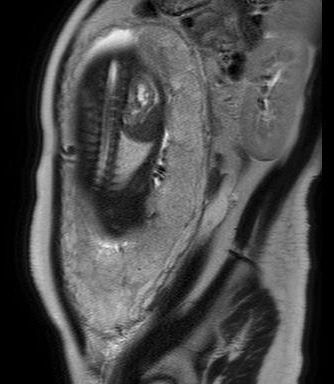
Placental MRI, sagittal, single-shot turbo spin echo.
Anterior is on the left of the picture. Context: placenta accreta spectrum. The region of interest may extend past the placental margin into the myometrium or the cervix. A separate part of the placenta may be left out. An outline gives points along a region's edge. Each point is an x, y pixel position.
The placenta accreta region of interest takes up about 15% of the picture's area.
Position of the placenta accreta region of interest: outline 154,23 180,32 198,58 208,136 204,192 193,237 147,309 135,326 107,337 85,322 64,284 61,171 66,164 75,211 88,240 109,250 127,247 140,235 152,194 165,172 170,139 170,84 137,38 142,26.